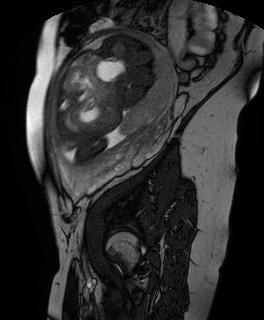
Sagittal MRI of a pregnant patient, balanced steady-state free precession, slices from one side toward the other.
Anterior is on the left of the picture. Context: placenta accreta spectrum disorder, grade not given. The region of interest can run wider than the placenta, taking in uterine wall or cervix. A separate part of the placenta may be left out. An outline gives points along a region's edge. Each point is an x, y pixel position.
Image 1: region of interest for placenta accreta, outline (135, 30) (151, 35) (166, 50) (175, 68) (176, 80) (176, 93) (165, 128) (154, 141) (143, 145) (131, 144) (122, 129) (127, 117) (152, 90) (158, 65) (153, 49) (134, 33).
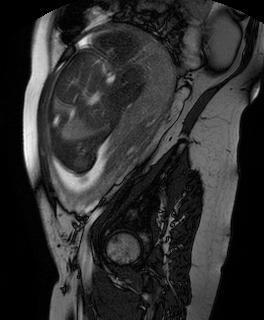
Image 2: region of interest, outline (128, 25) (151, 34) (163, 45) (175, 68) (175, 84) (168, 108) (155, 133) (117, 177) (109, 161) (111, 135) (129, 105) (143, 91) (149, 78) (141, 54) (141, 38).
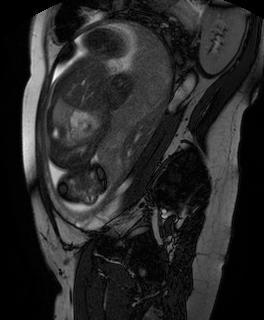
Image 3: region of interest, outline (133, 23) (155, 29) (163, 40) (171, 60) (172, 92) (132, 167) (109, 190) (98, 150) (114, 129) (114, 115) (134, 86) (138, 44).
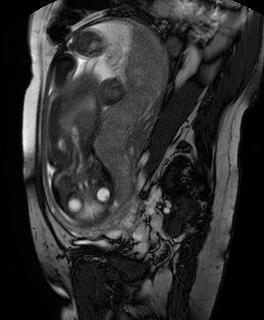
Image 4: region of interest, outline (132, 17) (159, 36) (168, 59) (167, 80) (159, 114) (133, 165) (134, 192) (129, 205) (121, 210) (116, 178) (95, 144) (104, 112) (130, 91).
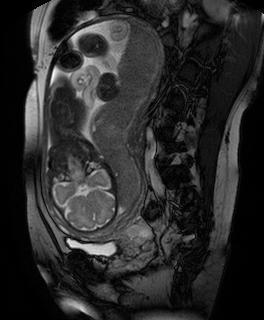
Image 5: region of interest, outline (133, 16) (147, 22) (159, 35) (164, 59) (144, 132) (143, 207) (137, 217) (125, 220) (115, 174) (92, 140) (91, 119) (99, 107) (112, 102) (120, 92) (119, 63) (130, 40).
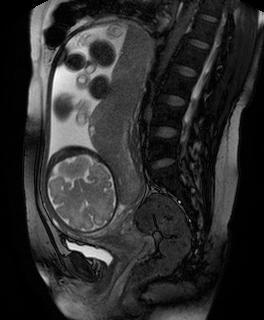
Image 6: region of interest, outline (133, 20) (148, 32) (152, 58) (138, 125) (144, 190) (137, 207) (128, 209) (119, 202) (116, 174) (96, 147) (90, 122) (111, 89) (113, 71).
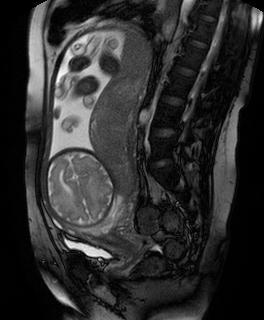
Image 7: region of interest, outline (129, 25) (146, 34) (151, 49) (150, 75) (137, 122) (140, 189) (133, 222) (135, 232) (150, 239) (136, 257) (124, 257) (87, 234) (107, 233) (119, 218) (123, 201) (109, 165) (93, 145) (90, 126) (101, 94) (120, 72).
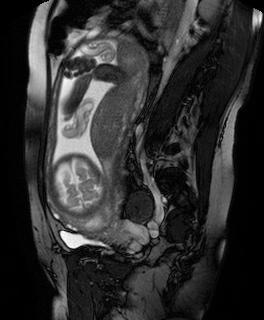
Image 8: region of interest, outline (120, 35) (131, 36) (143, 48) (147, 62) (147, 92) (141, 113) (130, 132) (125, 152) (125, 182) (115, 184) (94, 150) (92, 126) (95, 111) (105, 94) (125, 83) (128, 76) (118, 56).
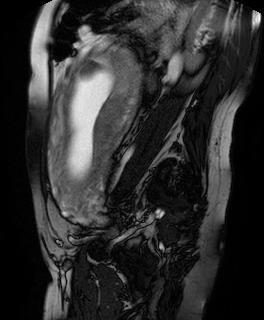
Image 9: region of interest, outline (124, 43) (137, 50) (141, 67) (139, 103) (111, 162) (106, 186) (94, 197) (79, 188) (92, 166) (96, 119) (113, 91) (117, 75) (114, 48).